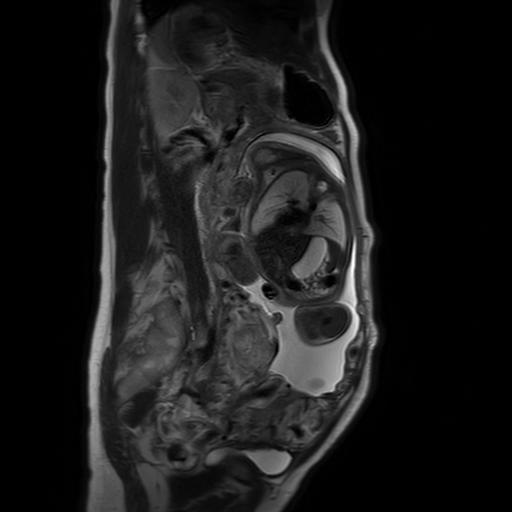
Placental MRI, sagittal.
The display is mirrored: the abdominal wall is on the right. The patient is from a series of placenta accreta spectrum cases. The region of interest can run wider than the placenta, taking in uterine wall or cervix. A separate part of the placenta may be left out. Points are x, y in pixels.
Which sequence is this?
Single-shot turbo spin echo (ssh-TSE).
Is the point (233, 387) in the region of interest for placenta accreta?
Yes, it lies within the region.
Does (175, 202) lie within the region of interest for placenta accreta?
No, it lies outside the region.